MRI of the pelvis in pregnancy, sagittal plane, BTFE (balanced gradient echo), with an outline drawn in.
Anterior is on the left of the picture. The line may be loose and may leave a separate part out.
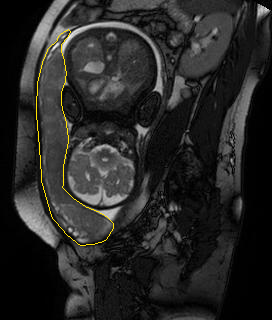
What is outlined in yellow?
The placenta accreta region of interest. It fills about 6% of the picture.